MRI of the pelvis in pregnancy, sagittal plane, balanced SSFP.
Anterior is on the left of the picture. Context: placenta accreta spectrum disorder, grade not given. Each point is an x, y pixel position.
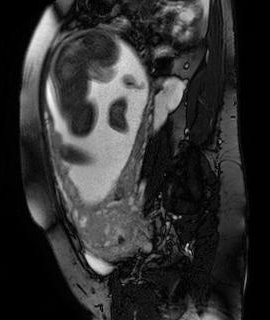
Position of the maternal bowel: (86, 19).
Position of the amniotic fluid: (128, 65), (103, 93), (96, 145) and (87, 174).
Position of the fetal limb: (73, 89).
Position of the myometrium: (122, 192).
Position of the placenta: (98, 225).